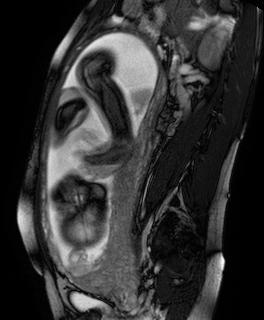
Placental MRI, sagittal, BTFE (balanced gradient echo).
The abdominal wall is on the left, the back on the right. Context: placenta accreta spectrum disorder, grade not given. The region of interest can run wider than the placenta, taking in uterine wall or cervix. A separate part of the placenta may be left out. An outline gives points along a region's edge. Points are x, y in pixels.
- The placental region of interest spans about 55% of the picture's height.
Placental region of interest: outline (140, 134) (146, 140) (150, 156) (143, 187) (134, 206) (135, 268) (139, 297) (134, 308) (120, 309) (112, 302) (82, 290) (66, 275) (65, 267) (74, 276) (81, 276) (102, 254) (108, 242) (114, 177) (137, 151).